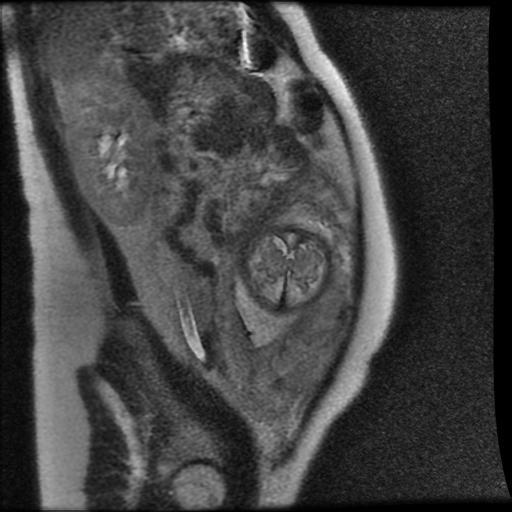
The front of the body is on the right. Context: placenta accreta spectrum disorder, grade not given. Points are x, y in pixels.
Placental MRI, sagittal, single-shot turbo spin echo.
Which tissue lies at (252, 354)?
Placenta.
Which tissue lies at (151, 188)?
Maternal kidney.
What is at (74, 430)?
Gluteal muscle.
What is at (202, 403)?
Iliopsoas muscle.
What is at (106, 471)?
Hip bone.